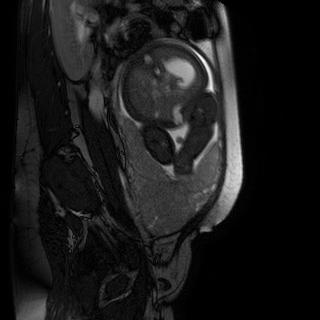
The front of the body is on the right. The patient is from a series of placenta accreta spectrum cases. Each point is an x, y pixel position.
Sagittal MRI of the gravid uterus, balanced SSFP.
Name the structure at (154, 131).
Fetal limb.
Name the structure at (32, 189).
Subcutaneous fat.
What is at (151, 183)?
Placenta.
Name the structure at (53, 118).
Iliopsoas muscle.
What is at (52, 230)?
Gluteal muscle.